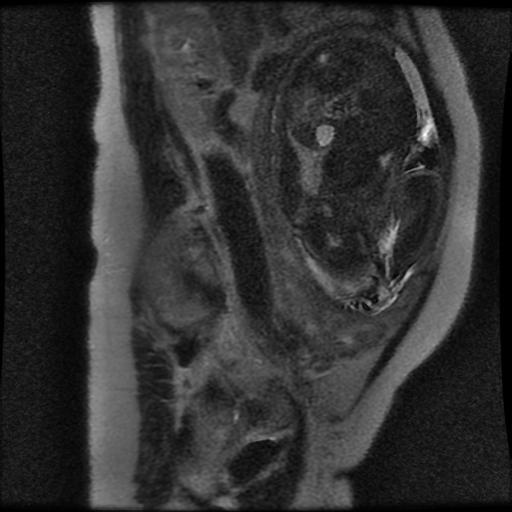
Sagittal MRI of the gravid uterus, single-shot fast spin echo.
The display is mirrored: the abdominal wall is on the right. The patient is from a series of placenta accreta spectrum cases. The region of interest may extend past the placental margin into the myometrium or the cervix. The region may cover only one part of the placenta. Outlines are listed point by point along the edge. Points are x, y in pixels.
Position of the placenta accreta region of interest: outline 264,207 277,273 280,320 300,344 337,359 370,346 405,319 426,270 406,282 391,312 386,307 368,316 358,315 320,290 304,266 294,233 276,210.
- From top to bottom the region covers roughly 30% of the picture.